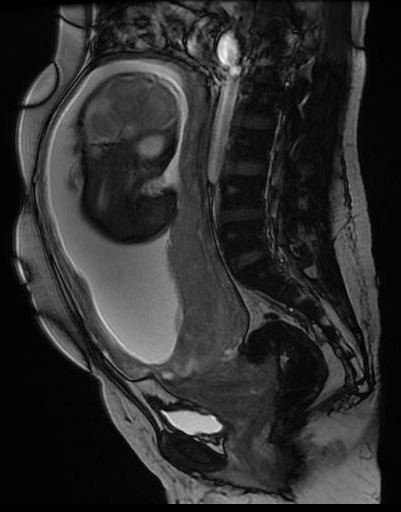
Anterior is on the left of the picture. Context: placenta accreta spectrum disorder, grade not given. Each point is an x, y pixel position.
Sagittal MRI of a pregnant patient, balanced SSFP.
Fetal brain: (133, 104).
Maternal vertebral body: (247, 233).
Placenta: (184, 249).
Amniotic fluid: (125, 272).
Rectum or sigmoid colon: (275, 337) and (305, 374).